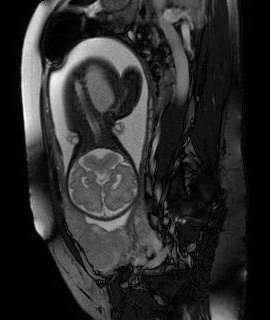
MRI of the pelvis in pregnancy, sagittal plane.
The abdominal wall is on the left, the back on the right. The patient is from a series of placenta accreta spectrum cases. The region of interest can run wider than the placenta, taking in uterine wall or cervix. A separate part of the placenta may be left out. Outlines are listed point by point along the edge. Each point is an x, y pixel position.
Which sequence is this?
Balanced SSFP.
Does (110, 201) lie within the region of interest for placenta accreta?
No, it is outside.
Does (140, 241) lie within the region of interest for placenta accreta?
Yes, it lies within the region.
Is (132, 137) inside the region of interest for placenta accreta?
No.
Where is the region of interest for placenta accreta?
Region of interest for placenta accreta: outline 63,177 66,199 85,217 90,226 99,226 107,231 121,229 138,200 159,241 159,252 146,263 124,261 111,268 96,269 71,233 60,195.